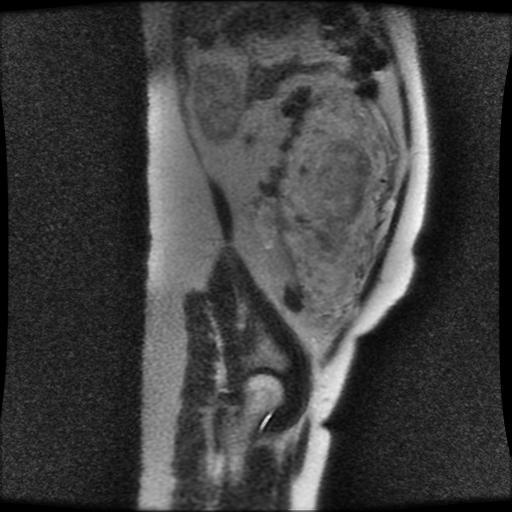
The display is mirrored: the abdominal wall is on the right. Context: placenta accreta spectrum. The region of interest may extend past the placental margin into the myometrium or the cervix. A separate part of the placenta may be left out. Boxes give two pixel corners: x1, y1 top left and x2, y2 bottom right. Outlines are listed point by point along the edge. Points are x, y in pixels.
Placental MRI, sagittal, single-shot turbo spin echo (ssh-TSE), slices from one side toward the other.
Image 1: placental region of interest, box x1=278 y1=89 x2=398 y2=315.
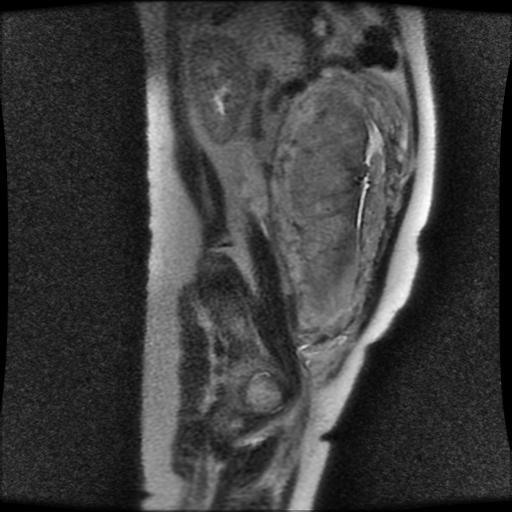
Image 2: region of interest, box x1=271 y1=69 x2=410 y2=347.
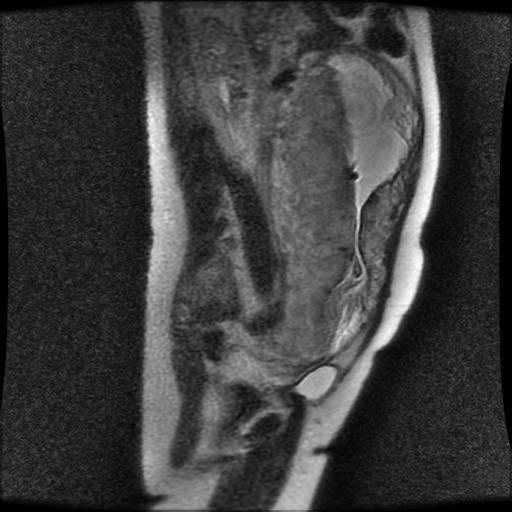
Image 3: region of interest, box x1=257 y1=68 x2=354 y2=372.
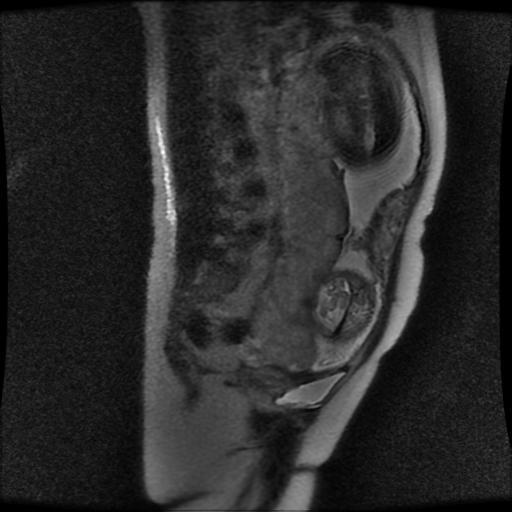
Image 4: region of interest, outline 306,69 282,84 273,131 281,217 238,374 242,382 271,389 300,381 317,355 303,303 346,231 343,185 318,133.
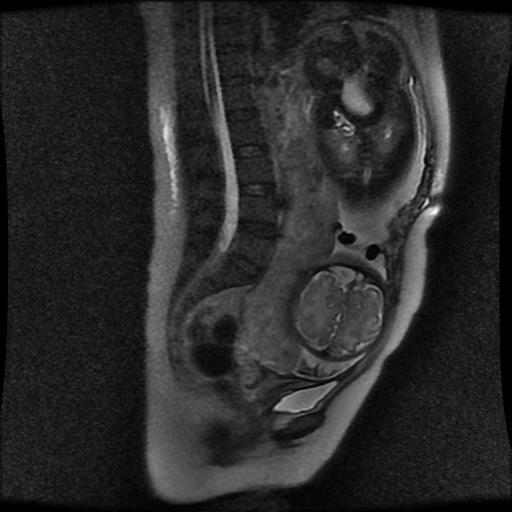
Image 5: region of interest, outline 289,99 285,120 266,123 279,155 285,213 276,248 244,305 233,337 237,380 246,400 252,402 291,389 299,380 293,371 298,348 283,322 283,300 297,267 330,246 337,213 334,197 309,153 299,110.
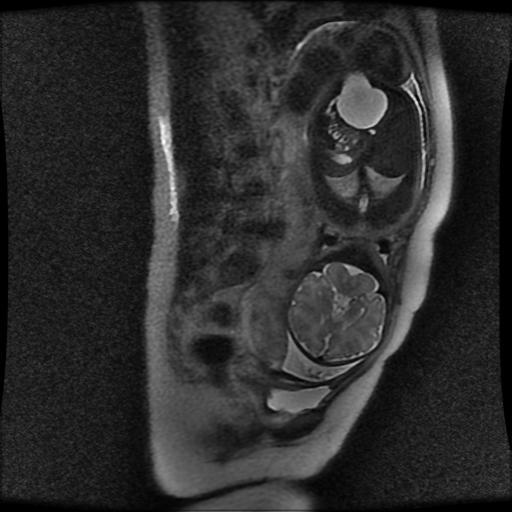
Image 6: region of interest, outline 280,111 268,127 268,136 284,230 272,247 267,266 242,297 240,315 248,349 238,358 233,373 248,382 271,381 286,354 283,299 311,251 314,235 313,216 298,178 301,125.
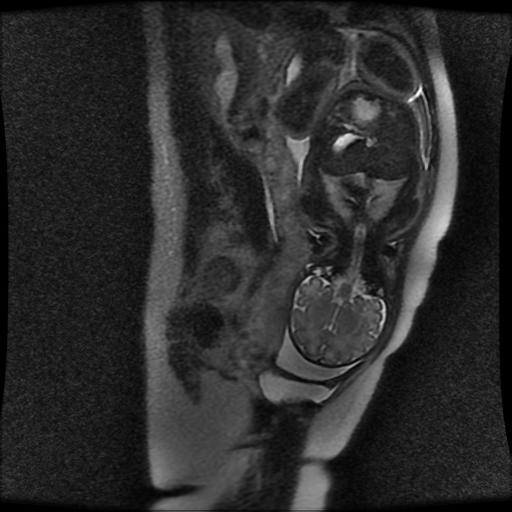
Image 7: region of interest, outline 268,100 266,169 276,208 276,233 281,243 237,319 243,333 238,342 239,360 258,369 279,349 286,285 309,251 292,203 296,167 273,120.
The region is largest on image 2.